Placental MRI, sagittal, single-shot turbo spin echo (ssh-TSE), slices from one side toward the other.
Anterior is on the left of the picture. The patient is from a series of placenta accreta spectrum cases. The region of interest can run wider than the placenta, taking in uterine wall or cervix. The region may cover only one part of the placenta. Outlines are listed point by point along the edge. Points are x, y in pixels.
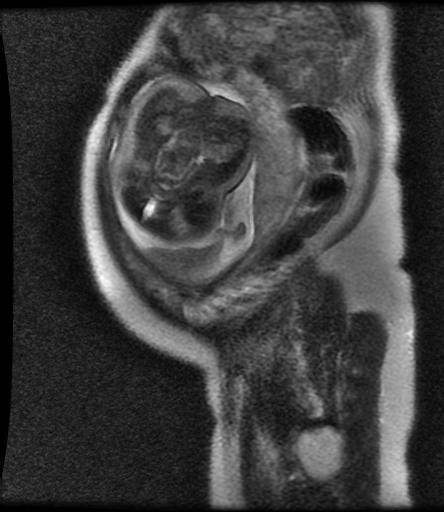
Image 1: region of interest for placenta accreta, outline 239,68 273,90 299,135 305,160 288,219 270,239 257,235 254,205 259,129 241,88.
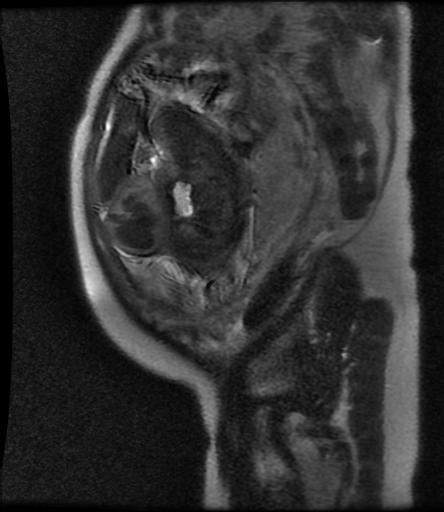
Image 2: region of interest, outline 275,61 297,91 313,126 316,168 307,211 293,240 279,256 260,262 255,225 259,186 253,157 282,123 284,95.
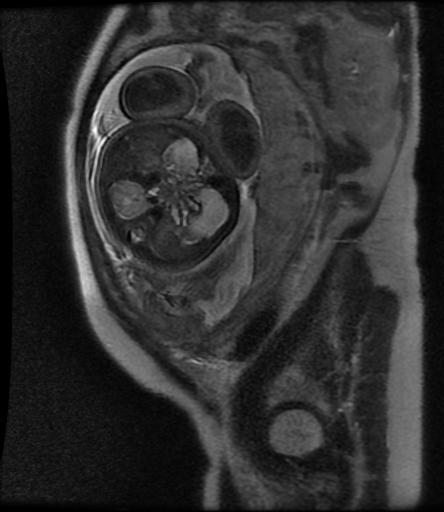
Image 3: region of interest, outline 234,43 246,44 278,64 300,87 322,148 322,187 305,231 266,304 243,319 236,340 217,354 186,346 207,340 220,330 254,289 266,147 253,86 238,63 231,47.
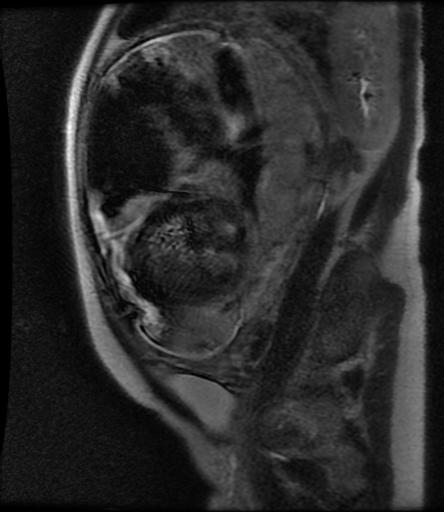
Image 4: region of interest, outline 251,33 270,36 299,67 317,100 326,144 312,218 273,308 256,370 243,382 229,384 195,375 195,365 226,351 238,338 260,266 263,211 259,186 268,144 265,102 249,49.
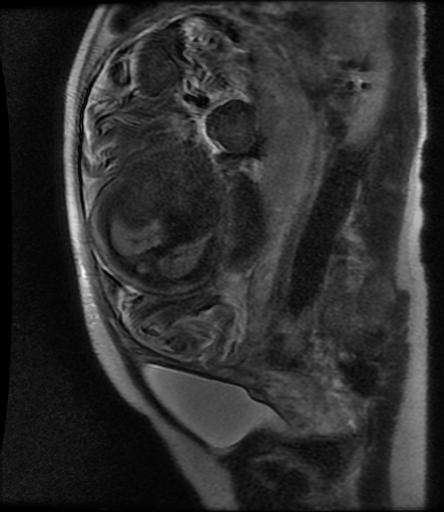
Image 5: region of interest, outline 258,27 282,41 299,73 312,109 317,147 268,346 270,367 302,371 317,380 317,393 300,405 271,402 253,389 207,373 244,351 251,282 268,242 261,178 267,130 259,115 256,77.
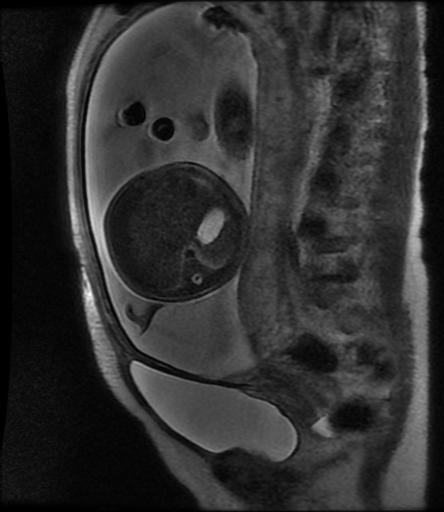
Image 6: region of interest, outline 264,33 286,34 300,75 304,128 283,232 283,274 296,321 285,354 329,378 337,392 327,413 302,425 282,403 232,383 257,365 239,296 258,153 253,39.
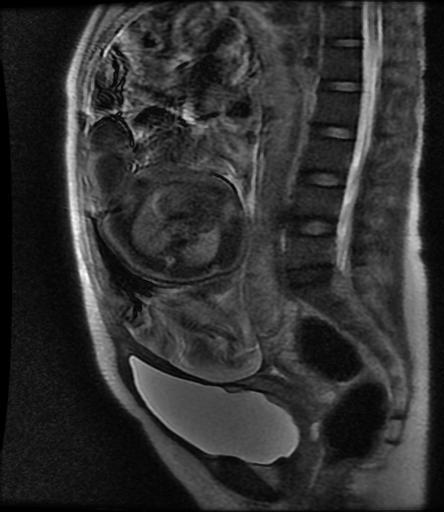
Image 7: region of interest, outline 248,19 279,34 300,100 297,134 284,177 279,289 293,305 301,360 335,385 333,402 318,417 303,418 281,396 235,384 263,364 244,282 252,240 265,79 265,63.
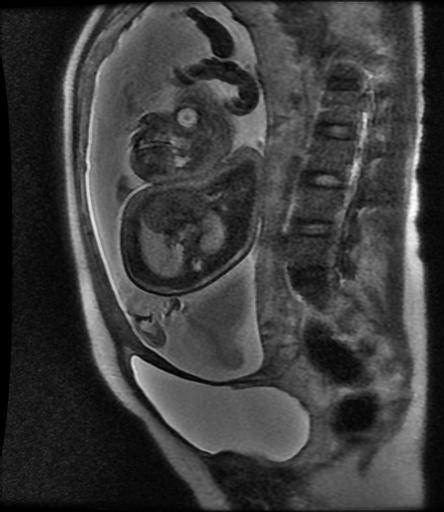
Image 8: region of interest, outline 243,9 277,17 302,61 306,134 293,169 281,227 284,275 298,312 297,351 306,367 298,385 271,385 261,380 267,354 258,308 257,266 271,125 259,46 243,19 231,10.
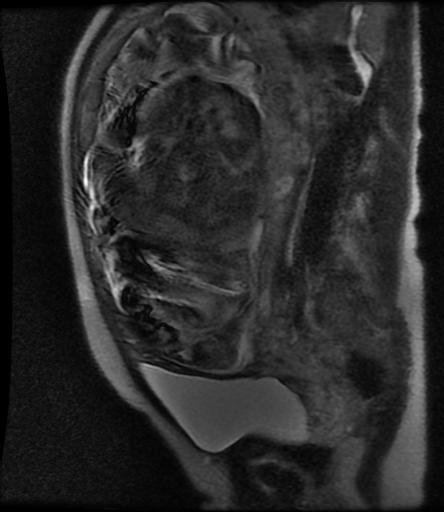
Image 9: region of interest, outline 246,10 276,14 293,32 307,80 309,168 283,251 291,270 292,333 313,350 312,371 300,378 272,377 257,367 259,258 274,187 262,115 263,61 245,24.
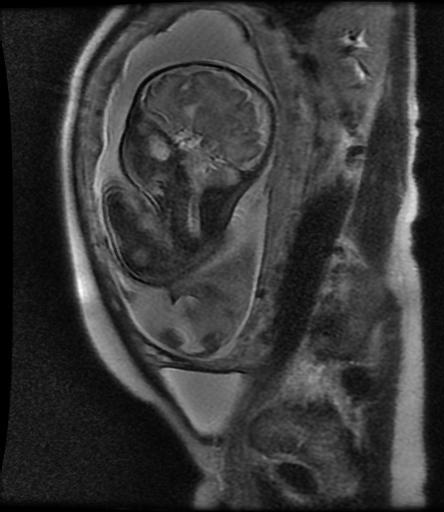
Image 10: region of interest, outline 255,11 266,12 297,46 316,123 275,316 271,352 249,371 233,368 230,355 245,333 261,283 271,214 271,182 281,148 283,122 248,21 246,13.
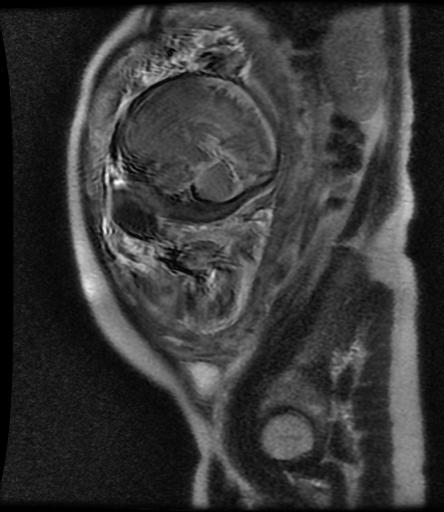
Image 11: region of interest, outline 235,21 269,24 281,34 324,79 328,106 316,218 305,250 246,348 214,358 183,332 222,331 243,320 286,182 283,113 268,80 253,69 252,50.